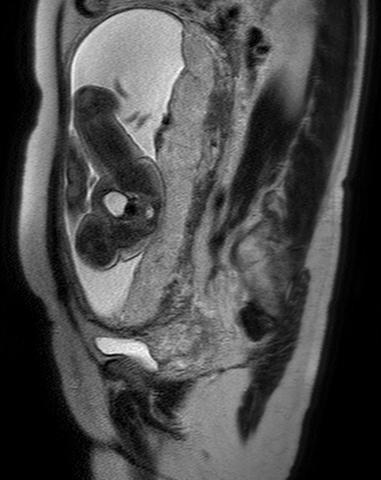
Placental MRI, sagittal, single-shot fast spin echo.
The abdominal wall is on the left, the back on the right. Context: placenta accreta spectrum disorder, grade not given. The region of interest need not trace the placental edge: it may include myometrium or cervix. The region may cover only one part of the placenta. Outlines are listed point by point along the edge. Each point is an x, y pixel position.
Measurements: The region of interest for placenta accreta takes up about 9% of the picture's area.
Region of interest for placenta accreta: outline 189,21 211,34 229,57 233,87 219,159 193,242 189,267 191,332 184,343 165,344 125,332 118,321 128,307 150,241 166,215 167,189 158,146 185,69.